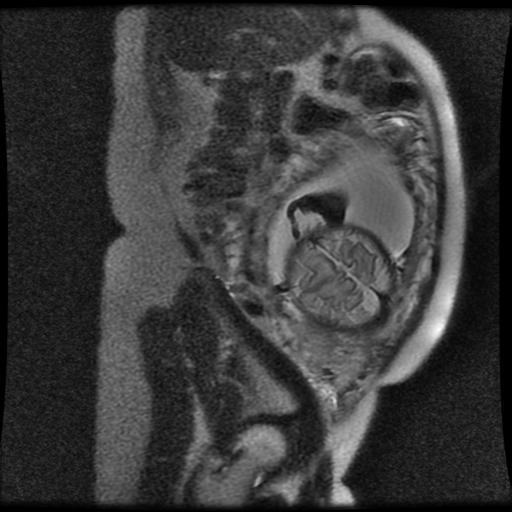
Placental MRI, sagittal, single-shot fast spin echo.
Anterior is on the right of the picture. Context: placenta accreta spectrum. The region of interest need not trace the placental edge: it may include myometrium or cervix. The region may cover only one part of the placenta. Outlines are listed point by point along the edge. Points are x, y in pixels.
Position of the placental region of interest: outline 414,250 386,319 364,330 348,333 322,328 287,312 275,314 280,340 303,357 328,388 359,386 392,343 415,289 418,257.
From top to bottom the region covers roughly 25% of the picture. It takes up about 2% of the picture's area.